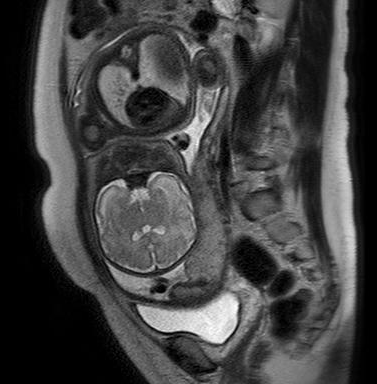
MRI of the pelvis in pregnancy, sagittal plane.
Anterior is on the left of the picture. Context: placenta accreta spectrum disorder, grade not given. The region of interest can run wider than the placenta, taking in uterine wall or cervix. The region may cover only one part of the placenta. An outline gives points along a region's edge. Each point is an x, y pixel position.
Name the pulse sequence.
Single-shot turbo spin echo.
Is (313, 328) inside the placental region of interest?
No, it lies outside the region.
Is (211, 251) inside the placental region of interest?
Yes, it is inside.
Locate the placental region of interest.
Placental region of interest: outline (204, 134) (210, 135) (214, 175) (224, 208) (228, 234) (222, 277) (213, 295) (173, 299) (171, 294) (185, 283) (185, 265) (200, 241) (201, 217) (196, 165) (202, 151).